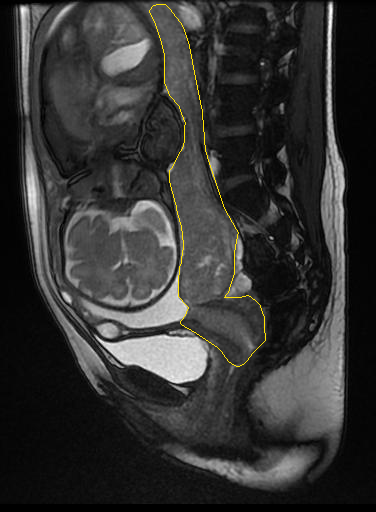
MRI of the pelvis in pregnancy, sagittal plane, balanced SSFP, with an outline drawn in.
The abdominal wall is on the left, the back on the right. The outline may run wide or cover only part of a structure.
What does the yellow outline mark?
The region of interest for placenta accreta. It is at most about 15% as thick as it is long. It spans about 70% of the picture's height.